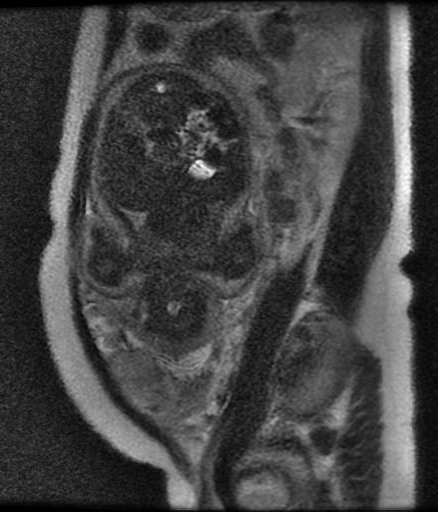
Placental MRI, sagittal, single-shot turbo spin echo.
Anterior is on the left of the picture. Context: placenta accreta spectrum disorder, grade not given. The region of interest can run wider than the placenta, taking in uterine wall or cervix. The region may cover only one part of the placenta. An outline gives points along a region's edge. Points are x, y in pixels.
Position of the placental region of interest: outline (78, 288) (84, 289) (108, 312) (128, 348) (146, 351) (164, 368) (179, 376) (208, 368) (218, 350) (213, 394) (181, 423) (158, 419) (135, 404) (112, 373) (100, 349).
The region is at most about 30% as thick as it is long.